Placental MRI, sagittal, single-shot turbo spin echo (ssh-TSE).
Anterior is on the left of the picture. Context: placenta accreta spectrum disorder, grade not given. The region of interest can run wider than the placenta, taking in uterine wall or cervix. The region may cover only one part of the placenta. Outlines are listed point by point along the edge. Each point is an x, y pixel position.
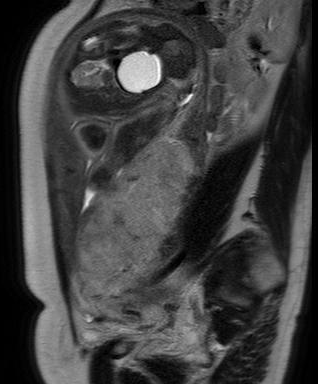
Region of interest for placenta accreta: outline (162, 135) (181, 136) (195, 149) (204, 171) (175, 247) (112, 301) (81, 300) (71, 277) (81, 224) (116, 183) (120, 165).
- The region takes up about 11% of the picture's area.
- At its thickest the region measures about 45% of its long extent.